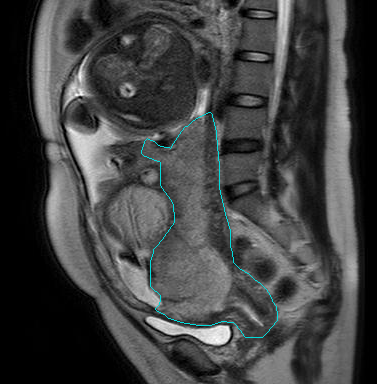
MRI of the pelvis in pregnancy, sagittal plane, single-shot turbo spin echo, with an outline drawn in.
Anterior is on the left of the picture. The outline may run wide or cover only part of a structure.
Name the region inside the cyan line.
The placental region of interest. At its thickest the region measures about 35% of its long extent. It spans about 60% of the picture's height.